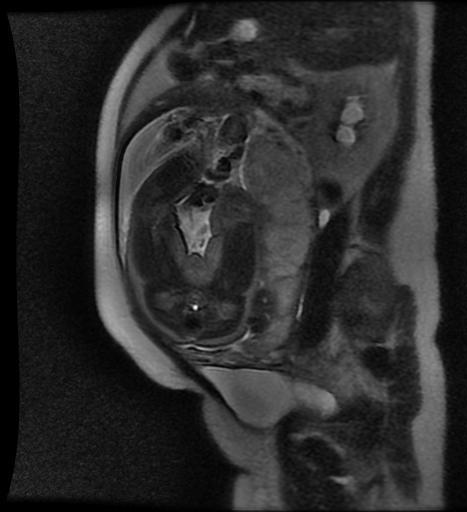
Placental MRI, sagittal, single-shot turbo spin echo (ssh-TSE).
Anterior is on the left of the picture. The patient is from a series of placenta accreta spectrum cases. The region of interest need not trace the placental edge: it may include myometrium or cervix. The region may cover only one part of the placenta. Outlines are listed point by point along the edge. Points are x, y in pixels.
Position of the placenta accreta region of interest: outline (268, 112) (308, 155) (314, 242) (295, 309) (291, 351) (274, 365) (232, 366) (197, 349) (226, 349) (239, 344) (247, 335) (267, 330) (276, 317) (273, 285) (259, 268) (261, 218) (243, 170) (247, 139) (256, 121).
- From top to bottom the region covers roughly 50% of the picture.